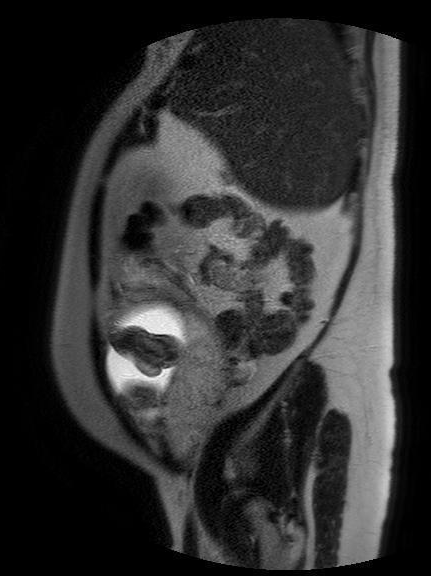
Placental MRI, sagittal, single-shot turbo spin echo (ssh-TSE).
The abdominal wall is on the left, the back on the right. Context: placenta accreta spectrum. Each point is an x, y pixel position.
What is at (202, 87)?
Maternal liver.
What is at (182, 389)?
Placenta.
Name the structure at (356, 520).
Subcutaneous fat.
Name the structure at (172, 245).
Maternal bowel.
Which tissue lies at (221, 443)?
Iliopsoas muscle.